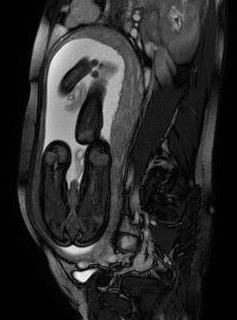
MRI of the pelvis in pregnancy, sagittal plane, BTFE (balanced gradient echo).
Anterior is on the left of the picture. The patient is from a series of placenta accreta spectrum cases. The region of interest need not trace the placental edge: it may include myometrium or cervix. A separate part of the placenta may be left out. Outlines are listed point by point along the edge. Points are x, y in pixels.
At its thickest the placenta accreta region of interest measures about 10% of its long extent. It takes up about 6% of the picture's area.
Placenta accreta region of interest: outline 87,25 117,30 127,40 132,47 144,85 138,122 126,161 122,207 110,241 104,244 111,208 111,129 113,118 120,106 125,76 124,58 107,44 85,37 70,39 52,51 66,32.